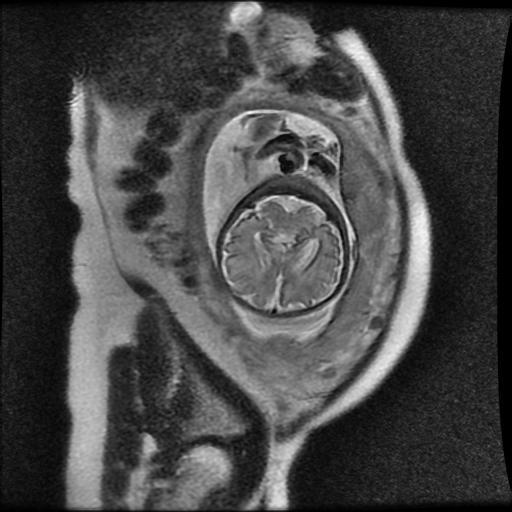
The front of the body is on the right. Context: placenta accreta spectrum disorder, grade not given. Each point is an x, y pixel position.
Sagittal MRI of a pregnant patient, single-shot turbo spin echo (ssh-TSE).
Position of the amniotic fluid: (222, 179).
Position of the placenta: (373, 220) and (281, 374).
Position of the fetal brain: (248, 265).
Position of the subcutaneous fat: (111, 315) and (91, 395).
Position of the gluteal muscle: (126, 361).
Position of the hip or thigh muscle: (248, 450).